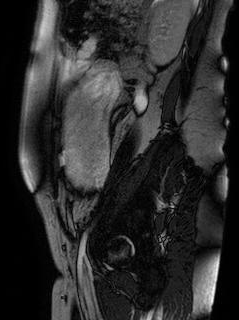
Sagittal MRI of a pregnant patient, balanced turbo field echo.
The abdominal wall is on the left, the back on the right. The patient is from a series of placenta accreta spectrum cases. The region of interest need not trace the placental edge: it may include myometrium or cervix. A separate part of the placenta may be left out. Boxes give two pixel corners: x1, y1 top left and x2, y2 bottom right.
The placental region of interest spans about 35% of the picture's height. It is at most about 40% as thick as it is long.
{"placental region of interest": "box x1=62 y1=72 x2=119 y2=188"}